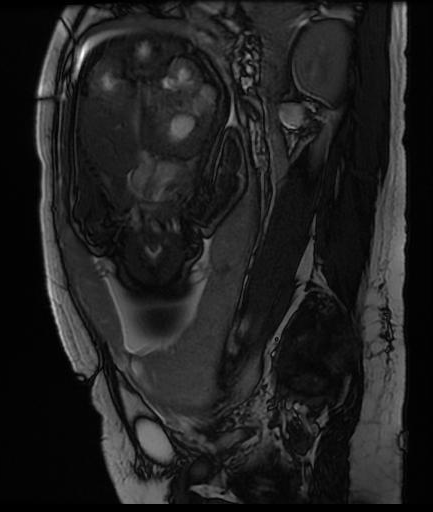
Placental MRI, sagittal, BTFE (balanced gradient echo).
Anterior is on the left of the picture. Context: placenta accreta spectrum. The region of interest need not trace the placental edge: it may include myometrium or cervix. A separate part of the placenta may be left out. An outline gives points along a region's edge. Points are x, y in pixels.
Region of interest for placenta accreta: outline 254,170 258,230 218,387 206,403 165,418 121,375 76,303 64,252 64,219 71,212 114,307 127,355 145,359 166,352 187,336 205,292 217,239 246,193.
The region takes up about 7% of the picture's area.